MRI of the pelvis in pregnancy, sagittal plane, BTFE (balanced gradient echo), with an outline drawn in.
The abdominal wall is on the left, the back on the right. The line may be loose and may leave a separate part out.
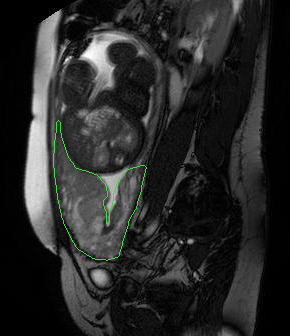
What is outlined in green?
The placenta accreta region of interest. It fills about 5% of the picture.